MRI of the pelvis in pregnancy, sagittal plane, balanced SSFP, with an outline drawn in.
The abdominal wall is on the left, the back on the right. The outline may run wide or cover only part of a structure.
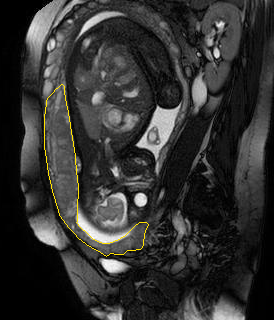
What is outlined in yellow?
The placental region of interest. From top to bottom the region covers roughly 50% of the picture. It is at most about 15% as thick as it is long.